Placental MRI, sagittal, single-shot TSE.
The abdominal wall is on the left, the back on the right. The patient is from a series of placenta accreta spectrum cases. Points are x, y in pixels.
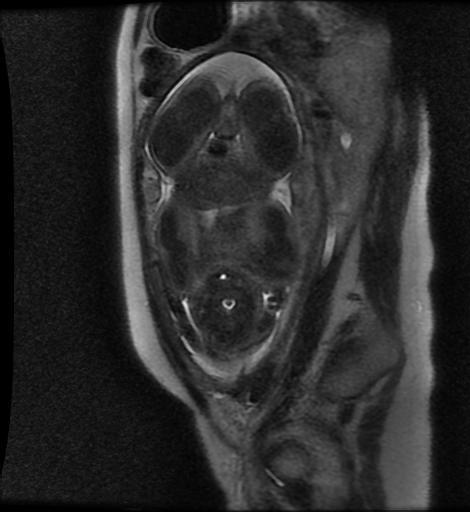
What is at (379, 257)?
Paraspinal muscle.
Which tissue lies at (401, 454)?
Subcutaneous fat.
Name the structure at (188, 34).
Maternal bowel.